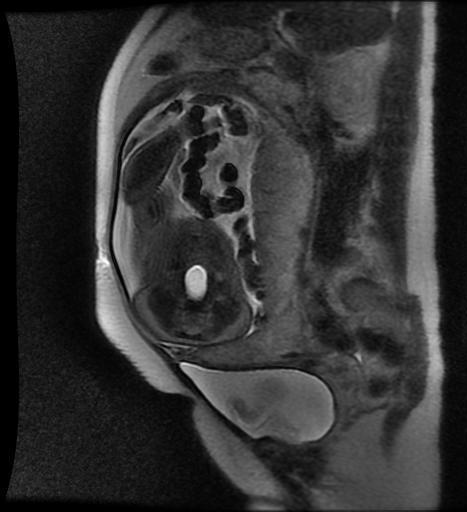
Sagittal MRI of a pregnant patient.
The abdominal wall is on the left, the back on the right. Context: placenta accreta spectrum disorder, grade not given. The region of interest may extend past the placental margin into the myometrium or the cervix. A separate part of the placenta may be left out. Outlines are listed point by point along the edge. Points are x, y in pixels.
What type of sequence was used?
Single-shot turbo spin echo.
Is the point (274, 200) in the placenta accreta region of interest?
Yes.
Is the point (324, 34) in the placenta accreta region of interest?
No, it is outside.
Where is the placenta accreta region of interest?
Placenta accreta region of interest: outline 264,110 304,144 317,173 306,259 307,302 328,345 357,363 356,390 347,394 301,370 225,370 203,364 189,354 255,334 266,315 265,282 251,207 251,174.